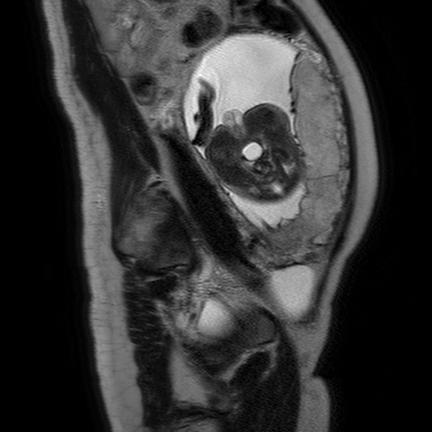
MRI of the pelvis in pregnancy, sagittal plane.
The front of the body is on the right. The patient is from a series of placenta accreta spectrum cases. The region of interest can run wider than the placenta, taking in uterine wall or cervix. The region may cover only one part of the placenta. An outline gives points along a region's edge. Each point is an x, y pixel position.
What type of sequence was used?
Single-shot turbo spin echo.
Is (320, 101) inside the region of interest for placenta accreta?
Yes.
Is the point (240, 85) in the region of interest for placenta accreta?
No, it is outside.
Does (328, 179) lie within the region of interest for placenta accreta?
Yes, it is inside.
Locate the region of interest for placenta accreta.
Region of interest for placenta accreta: outline (305, 54) (297, 54) (291, 66) (291, 87) (309, 188) (294, 223) (260, 232) (268, 264) (312, 259) (329, 248) (347, 187) (349, 152) (337, 87) (323, 59).